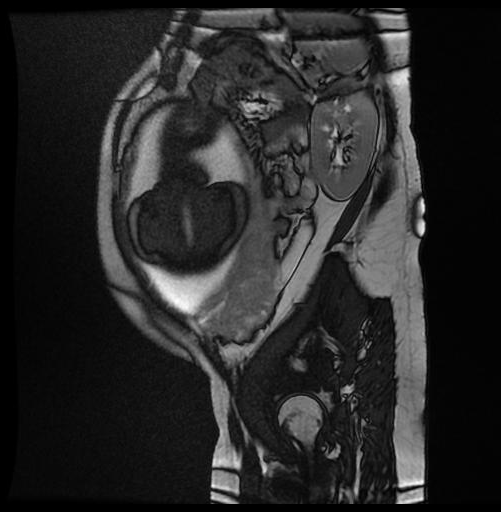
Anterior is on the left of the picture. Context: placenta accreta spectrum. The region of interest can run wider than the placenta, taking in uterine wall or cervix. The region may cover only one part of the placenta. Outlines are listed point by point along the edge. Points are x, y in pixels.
Sagittal MRI of the gravid uterus, balanced turbo field echo, slices from one side toward the other.
Image 1: placental region of interest, outline (252, 149) (268, 195) (278, 266) (277, 296) (268, 319) (249, 339) (216, 341) (195, 316) (232, 270) (251, 223) (253, 182) (247, 156).
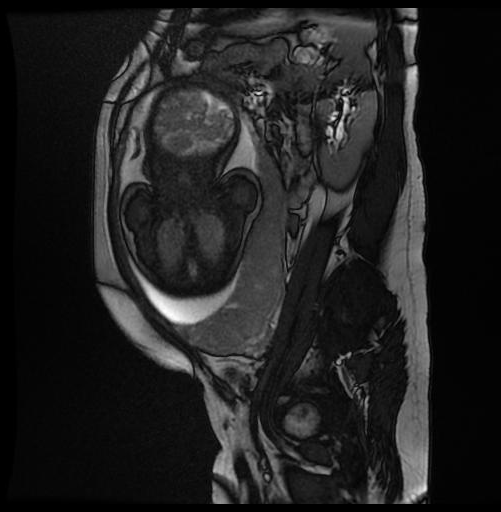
Image 2: region of interest, outline (260, 141) (276, 160) (284, 197) (286, 277) (272, 332) (258, 361) (249, 356) (217, 356) (195, 347) (175, 325) (203, 322) (223, 304) (263, 207).
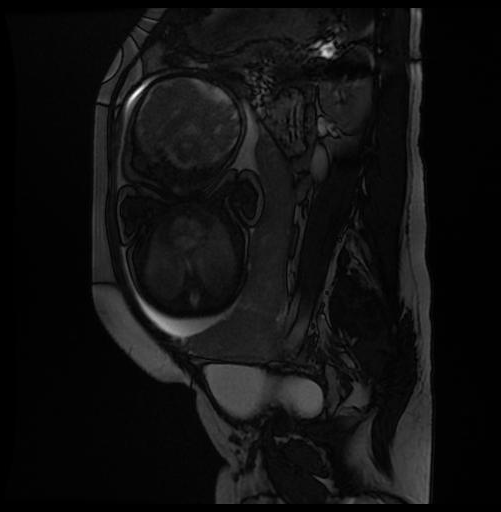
Image 3: region of interest, outline (266, 130) (291, 179) (291, 234) (279, 329) (284, 355) (260, 365) (206, 360) (182, 339) (214, 325) (238, 300) (248, 275) (251, 244) (266, 210) (267, 194) (255, 148).
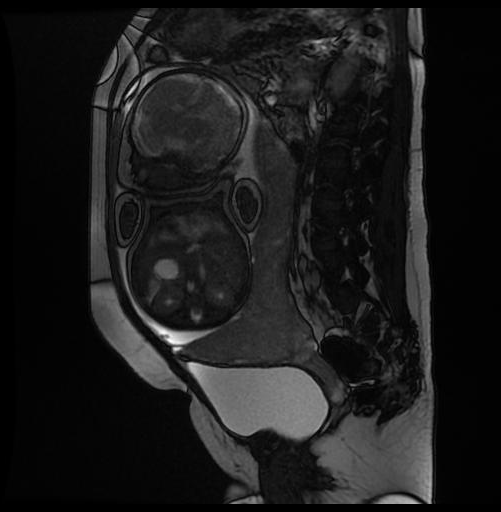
Image 4: region of interest, outline (262, 116) (280, 132) (295, 159) (289, 240) (291, 288) (315, 333) (318, 353) (336, 373) (335, 386) (288, 365) (229, 366) (200, 361) (185, 354) (182, 346) (232, 321) (242, 312) (252, 290) (254, 238) (267, 207) (266, 188) (257, 165) (257, 127).
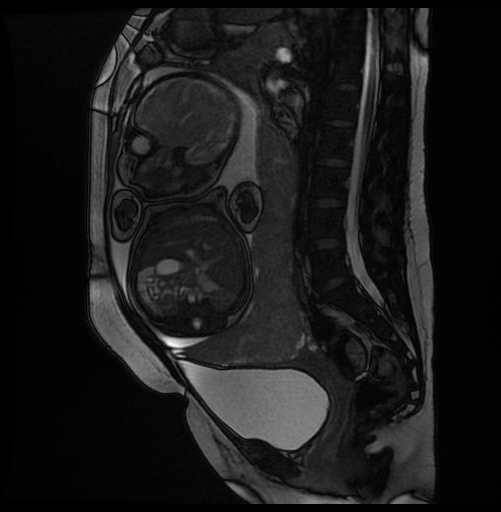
Image 5: region of interest, outline (261, 112) (282, 134) (295, 163) (290, 263) (318, 344) (354, 384) (346, 394) (332, 397) (308, 374) (286, 367) (225, 370) (193, 362) (182, 347) (233, 326) (254, 291) (253, 235) (264, 201) (257, 179).
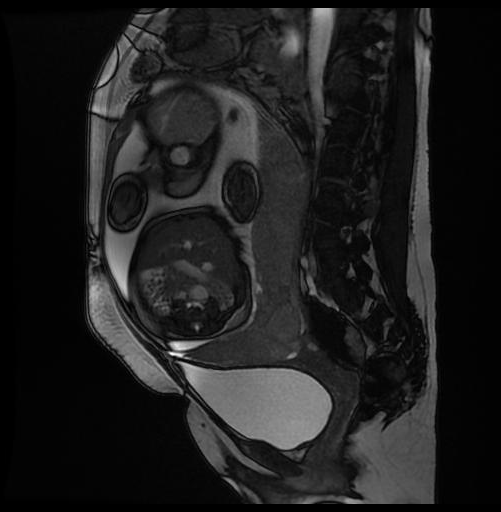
Image 6: region of interest, outline (260, 102) (297, 144) (306, 193) (298, 262) (303, 316) (314, 339) (353, 371) (358, 392) (343, 401) (297, 367) (209, 366) (180, 358) (187, 349) (236, 335) (253, 319) (251, 234) (264, 196).
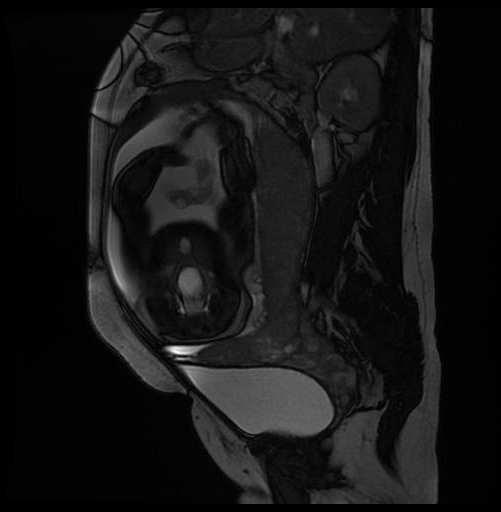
Image 7: region of interest, outline (263, 110) (284, 126) (309, 163) (312, 197) (301, 301) (312, 327) (343, 354) (352, 375) (357, 387) (340, 393) (315, 378) (277, 365) (211, 366) (193, 360) (200, 348) (230, 342) (252, 330) (269, 305) (259, 222).
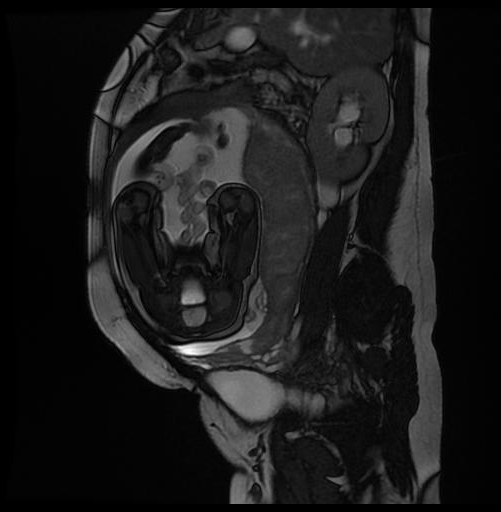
Image 8: region of interest, outline (267, 111) (283, 118) (302, 142) (315, 180) (315, 218) (298, 290) (299, 325) (293, 349) (281, 365) (211, 366) (213, 352) (250, 334) (268, 308) (262, 273) (265, 205) (261, 193) (247, 179) (244, 160) (251, 129).
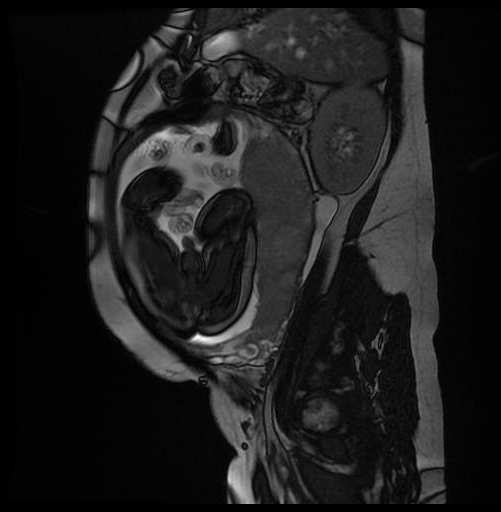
Image 9: region of interest, outline (248, 110) (291, 137) (310, 177) (314, 215) (295, 303) (279, 341) (261, 362) (232, 365) (204, 358) (204, 346) (237, 336) (253, 317) (260, 233) (241, 174).
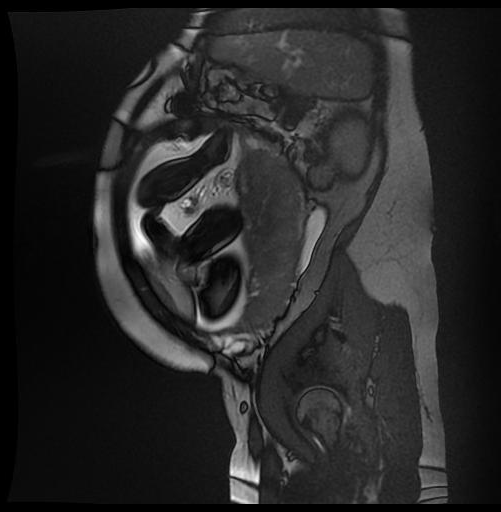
Image 10: region of interest, outline (256, 129) (276, 145) (297, 172) (305, 224) (297, 274) (279, 324) (264, 343) (228, 355) (203, 338) (228, 331) (247, 310) (247, 232) (236, 173) (244, 158) (244, 135).